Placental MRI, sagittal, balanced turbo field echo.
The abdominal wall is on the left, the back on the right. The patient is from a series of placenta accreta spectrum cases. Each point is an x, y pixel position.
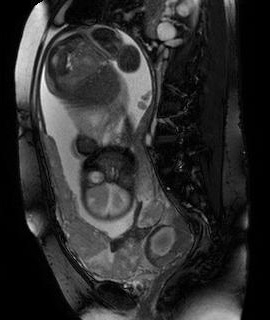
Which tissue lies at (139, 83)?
Amniotic fluid.
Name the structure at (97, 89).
Fetal trunk.
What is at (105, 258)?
Placenta.
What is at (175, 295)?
Rectum or sigmoid colon.
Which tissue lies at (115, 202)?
Fetal brain.